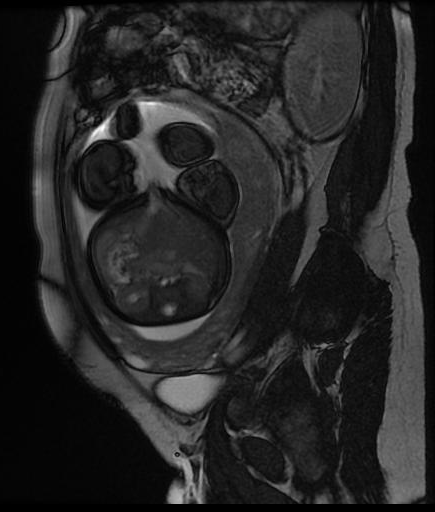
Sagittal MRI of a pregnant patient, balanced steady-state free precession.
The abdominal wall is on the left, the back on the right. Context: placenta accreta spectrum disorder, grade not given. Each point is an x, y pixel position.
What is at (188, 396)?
Maternal bladder.
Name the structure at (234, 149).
Placenta.
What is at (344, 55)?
Maternal kidney.
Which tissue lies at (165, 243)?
Fetal brain.
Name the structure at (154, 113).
Amniotic fluid.